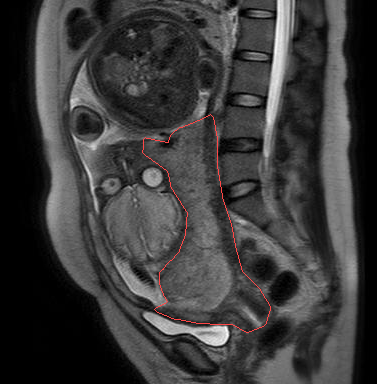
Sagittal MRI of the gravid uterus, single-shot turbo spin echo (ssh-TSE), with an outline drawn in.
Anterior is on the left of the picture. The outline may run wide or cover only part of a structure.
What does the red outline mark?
The placental region of interest. It takes up about 9% of the picture's area. It spans about 55% of the picture's height.